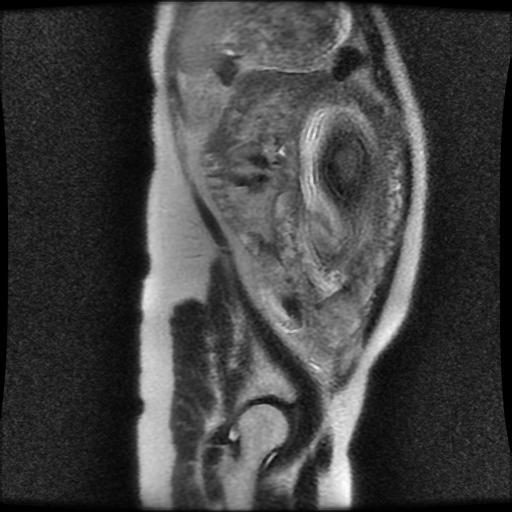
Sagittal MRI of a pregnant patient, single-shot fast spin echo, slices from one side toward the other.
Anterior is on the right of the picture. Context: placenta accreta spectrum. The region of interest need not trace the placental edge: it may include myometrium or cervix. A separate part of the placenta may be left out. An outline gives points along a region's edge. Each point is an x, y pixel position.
Image 1: placental region of interest, outline 291,220 281,223 274,236 294,281 300,310 307,321 309,339 314,345 327,348 348,341 387,264 388,228 384,224 378,236 369,242 342,289 323,298 315,282 309,279 301,260.
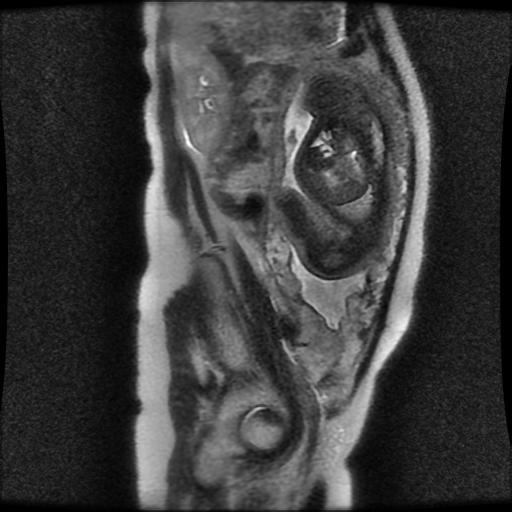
Image 2: region of interest, outline 278,249 272,251 271,264 296,315 293,349 315,393 327,401 344,394 358,365 372,323 371,272 368,285 351,295 351,313 341,317 334,330 305,303 299,282 288,270 287,251.
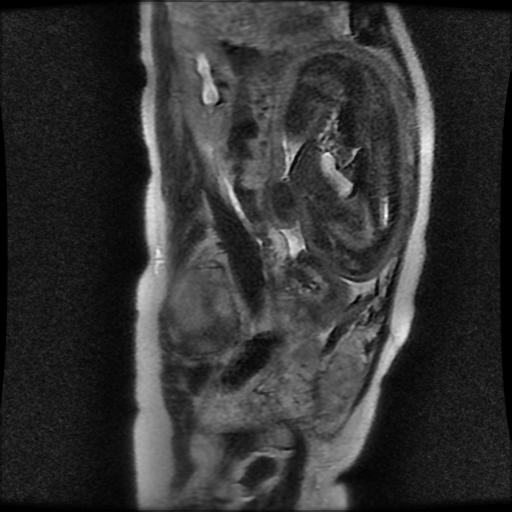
Image 3: region of interest, outline 278,246 265,253 279,341 261,374 259,389 250,393 251,414 255,419 285,419 314,437 328,438 365,390 369,374 367,329 347,340 326,369 318,367 314,322 288,289 284,252.
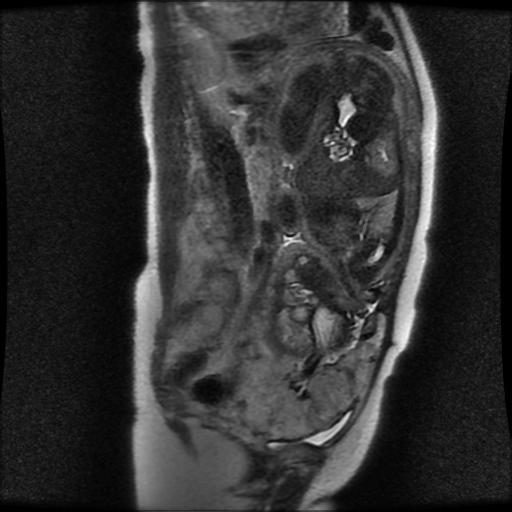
Image 4: region of interest, outline 256,291 232,355 225,403 228,424 244,436 267,442 295,442 336,426 371,372 381,345 386,303 371,313 349,352 303,382 292,362 277,360 267,352 263,330 267,312.
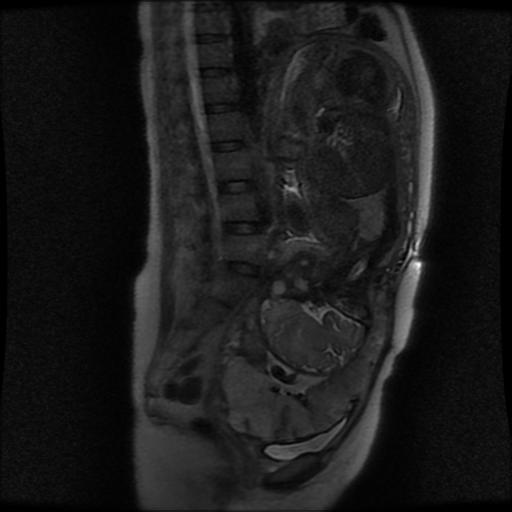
Image 5: region of interest, outline 390,269 373,271 374,323 359,354 331,380 301,394 283,395 269,376 254,293 241,303 223,335 208,405 234,438 257,446 299,443 347,416 383,344.
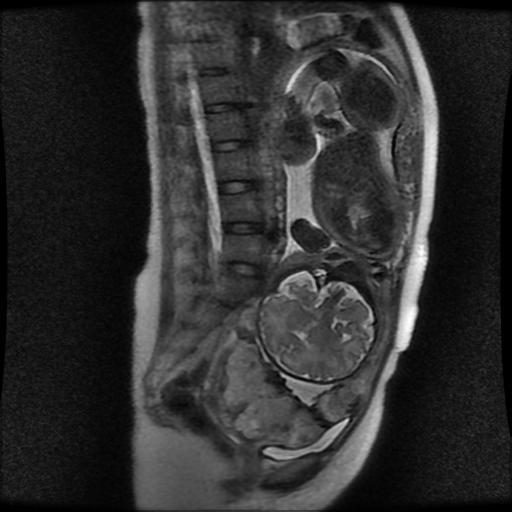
Image 6: region of interest, outline 386,274 385,329 374,354 347,385 304,408 259,354 254,339 255,300 230,324 211,355 202,394 216,422 232,440 299,449 313,445 349,417 364,396 386,344.
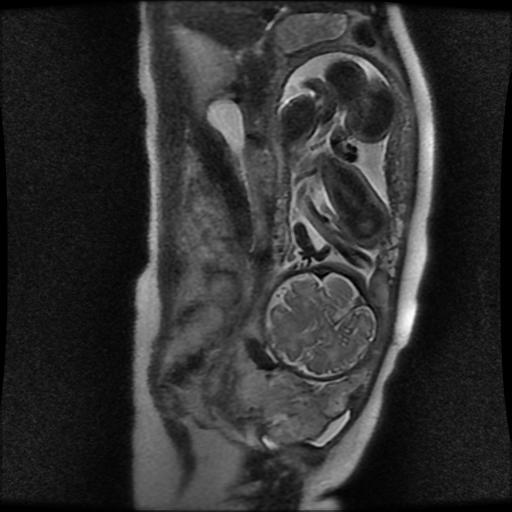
Image 7: region of interest, outline 380,262 369,276 369,287 383,312 379,339 349,376 333,381 319,394 287,379 260,348 258,323 275,269 268,267 254,301 215,360 207,384 221,420 242,433 261,432 279,445 313,438 350,407 384,346 390,306.
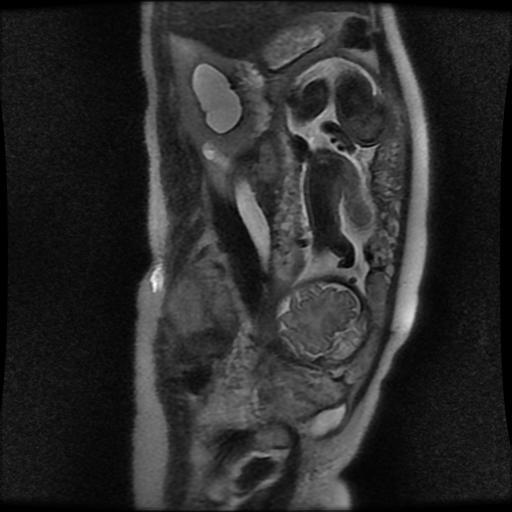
Image 8: region of interest, outline 381,238 369,278 373,328 363,350 338,369 305,370 285,362 272,327 282,284 276,272 255,333 256,389 265,405 296,415 323,412 337,406 363,375 381,336 390,284 389,256.
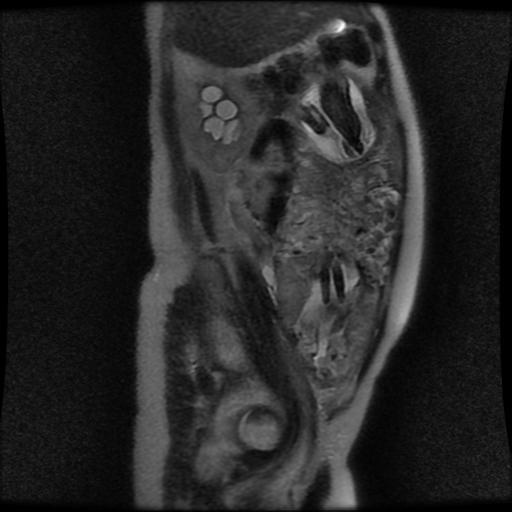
Image 9: region of interest, outline 313,242 288,251 276,248 275,274 302,364 317,384 331,385 352,375 363,355 376,323 385,275 376,255 361,247 361,279 353,288 347,325 330,338 317,367 312,356 316,322 300,325 298,321 315,272 319,248.
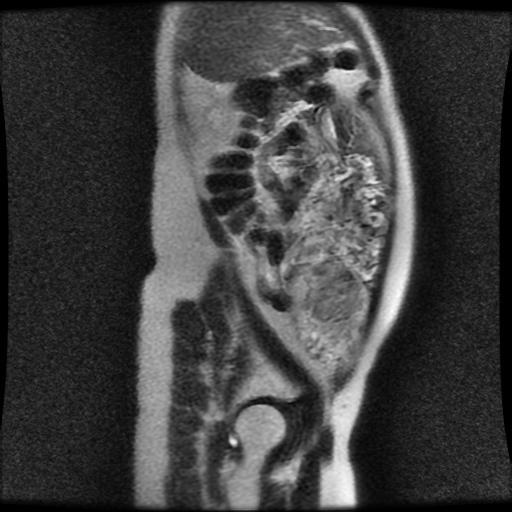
Image 10: region of interest, outline 318,241 298,243 284,265 285,286 310,353 340,359 358,340 369,285 355,264.